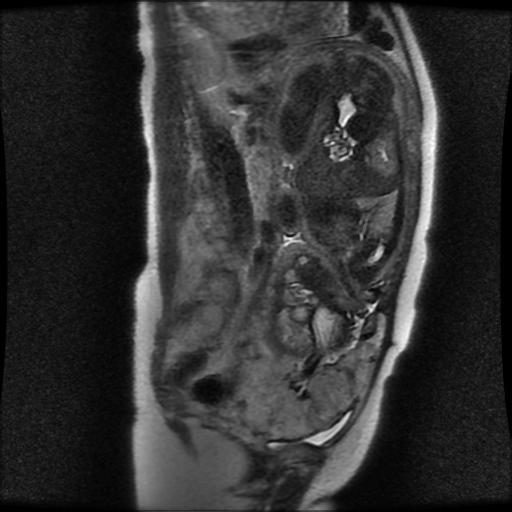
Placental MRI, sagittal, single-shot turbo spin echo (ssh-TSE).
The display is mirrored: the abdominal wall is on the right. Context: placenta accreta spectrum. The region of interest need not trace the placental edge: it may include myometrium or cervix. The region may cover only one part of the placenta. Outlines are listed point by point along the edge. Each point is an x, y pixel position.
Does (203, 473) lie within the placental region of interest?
No.
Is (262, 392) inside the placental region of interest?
Yes, it lies within the region.
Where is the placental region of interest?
Placental region of interest: outline 256,291 232,355 225,403 228,424 244,436 267,442 295,442 336,426 371,372 381,345 386,303 371,313 349,352 303,382 292,362 277,360 267,352 263,330 267,312.